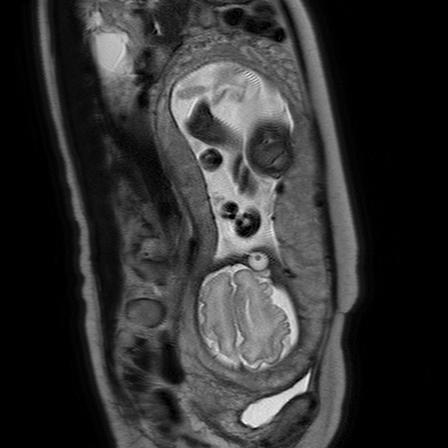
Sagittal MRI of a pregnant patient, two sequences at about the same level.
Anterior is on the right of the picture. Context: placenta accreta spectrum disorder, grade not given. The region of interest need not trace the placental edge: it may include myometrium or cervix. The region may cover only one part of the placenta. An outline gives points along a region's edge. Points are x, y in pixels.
Image 1, single-shot fast spin echo: region of interest for placenta accreta, outline 163,91 158,102 157,129 195,222 195,255 181,301 178,333 187,399 194,408 206,412 244,407 290,385 310,363 319,341 328,285 316,141 301,108 295,157 279,199 279,228 307,325 305,344 298,355 272,373 236,373 208,353 198,333 197,291 213,247 213,217 197,163 168,110.
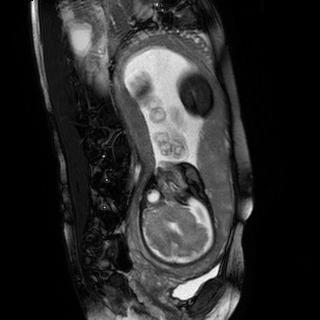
Image 2, balanced steady-state free precession: region of interest, outline 205,64 200,64 212,84 215,106 199,136 198,160 213,204 217,239 202,261 183,268 166,267 152,260 141,244 138,203 144,180 154,165 153,155 149,133 135,102 124,87 115,86 117,107 143,161 127,219 127,237 135,276 150,292 169,290 211,269 219,261 232,226 234,192 224,98.